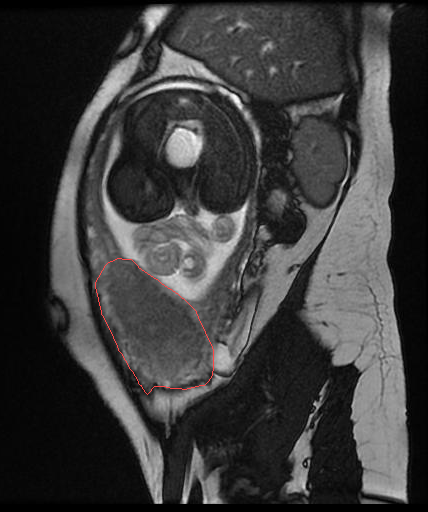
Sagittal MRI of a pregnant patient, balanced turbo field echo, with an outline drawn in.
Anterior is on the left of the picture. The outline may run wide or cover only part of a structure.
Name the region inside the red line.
The placenta accreta region of interest. It fills about 4% of the picture. It is at most about 55% as thick as it is long.